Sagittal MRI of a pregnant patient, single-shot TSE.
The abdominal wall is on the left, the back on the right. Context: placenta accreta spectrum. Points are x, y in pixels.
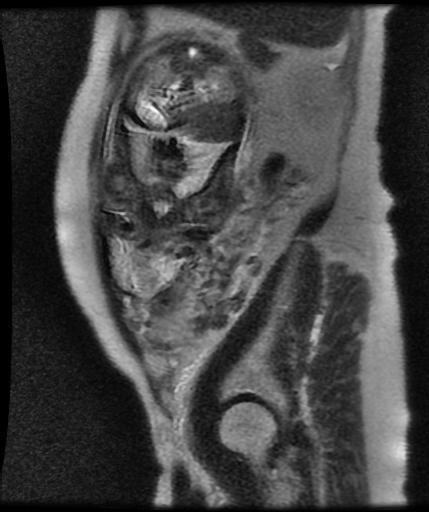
Position of the maternal liver: (312, 83) and (312, 139).
Position of the subcutaneous fat: (357, 164) and (380, 354).
Position of the gluteal muscle: (336, 396).
Position of the hip or thigh muscle: (233, 472).